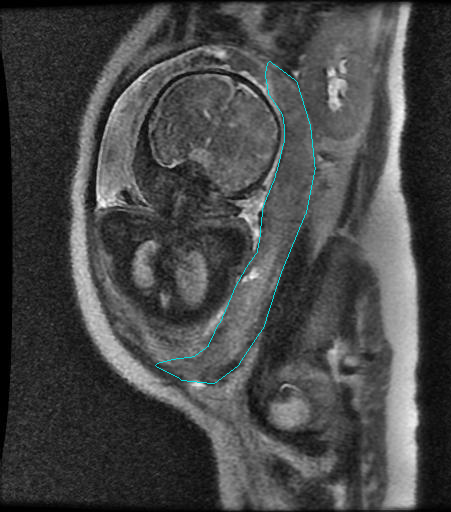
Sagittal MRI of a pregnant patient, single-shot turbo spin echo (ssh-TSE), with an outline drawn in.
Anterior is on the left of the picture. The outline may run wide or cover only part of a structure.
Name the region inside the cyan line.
The placental region of interest. At its thickest the region measures about 10% of its long extent. It fills about 5% of the picture.